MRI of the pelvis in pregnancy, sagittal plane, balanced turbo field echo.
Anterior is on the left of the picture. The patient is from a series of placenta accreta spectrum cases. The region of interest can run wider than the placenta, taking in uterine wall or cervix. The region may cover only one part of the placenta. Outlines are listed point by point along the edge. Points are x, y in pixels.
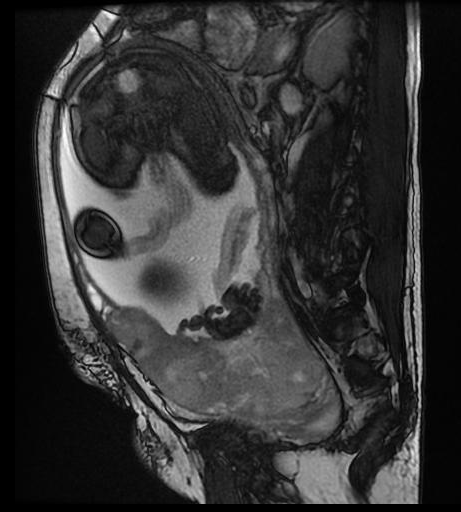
Position of the placental region of interest: outline 270,263 336,395 342,413 329,439 287,438 249,422 181,415 135,368 108,325 128,308 145,312 174,337 246,337 263,309 257,277.
- The region spans about 35% of the picture's height.